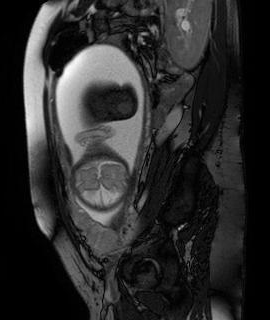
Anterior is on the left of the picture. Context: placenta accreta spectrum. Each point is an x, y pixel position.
MRI of the pelvis in pregnancy, sagittal plane, balanced turbo field echo.
Subcutaneous fat: (36, 83).
Fetal brain: (93, 175).
Placenta: (108, 237).
Femoral head: (131, 267).